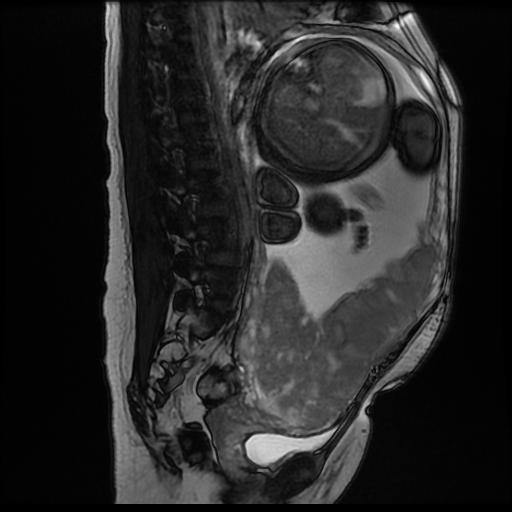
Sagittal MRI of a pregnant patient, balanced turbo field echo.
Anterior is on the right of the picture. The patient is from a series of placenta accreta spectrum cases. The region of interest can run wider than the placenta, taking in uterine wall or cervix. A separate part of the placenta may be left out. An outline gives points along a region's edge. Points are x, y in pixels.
{"placental region of interest": "outline (255, 239) (232, 349) (240, 388) (204, 419) (216, 440) (238, 445) (250, 432) (299, 437) (334, 424) (430, 310) (442, 276) (438, 255) (425, 243) (388, 262) (370, 285) (348, 292) (312, 321) (283, 265) (276, 257) (266, 261)"}
The region takes up about 10% of the picture's area. From top to bottom the region covers roughly 40% of the picture.